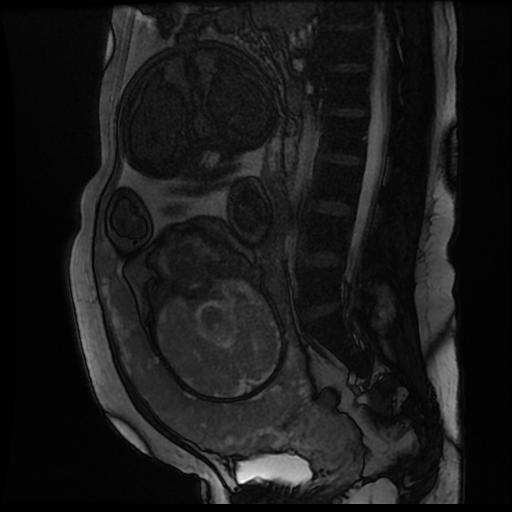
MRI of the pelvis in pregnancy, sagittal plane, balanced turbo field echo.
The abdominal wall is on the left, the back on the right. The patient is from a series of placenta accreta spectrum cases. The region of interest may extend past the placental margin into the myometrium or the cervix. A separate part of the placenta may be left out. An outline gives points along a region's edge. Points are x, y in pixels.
Region of interest for placenta accreta: outline (100, 243) (110, 248) (150, 348) (182, 388) (203, 402) (259, 401) (283, 371) (288, 352) (286, 329) (262, 261) (266, 248) (280, 243) (286, 290) (312, 393) (319, 403) (349, 422) (348, 442) (336, 460) (322, 469) (290, 452) (260, 457) (226, 454) (204, 449) (180, 435) (157, 412) (121, 360) (96, 280).
From top to bottom the region covers roughly 45% of the picture. It fills about 7% of the picture.